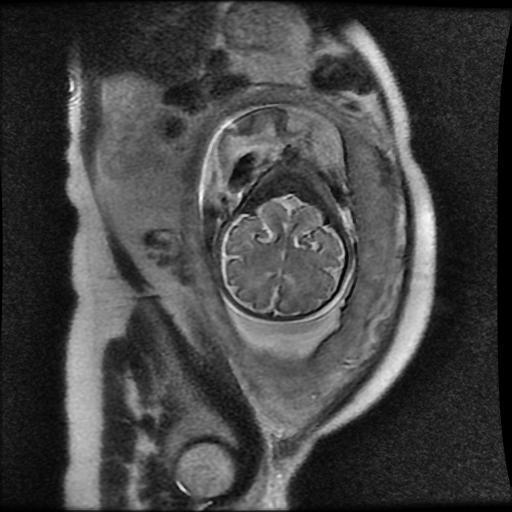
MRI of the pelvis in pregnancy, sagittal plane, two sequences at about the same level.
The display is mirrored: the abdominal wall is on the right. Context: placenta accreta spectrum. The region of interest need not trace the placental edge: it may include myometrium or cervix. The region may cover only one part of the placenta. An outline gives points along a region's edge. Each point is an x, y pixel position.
Image 1, single-shot turbo spin echo (ssh-TSE): region of interest for placenta accreta, outline 346,122 338,128 360,273 337,325 306,364 258,361 237,352 237,366 275,406 325,393 353,375 374,348 404,265 404,192 383,145.
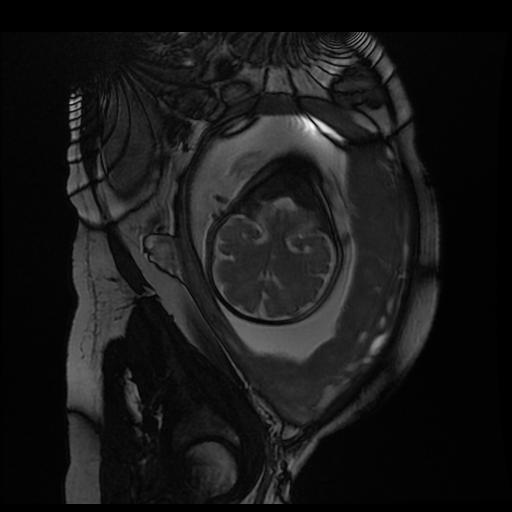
Image 2, BTFE (balanced gradient echo): region of interest, outline 362,154 348,154 346,167 345,204 355,233 356,283 337,323 337,335 298,366 282,359 236,359 287,422 311,425 372,365 396,316 408,276 409,231 399,175 392,158.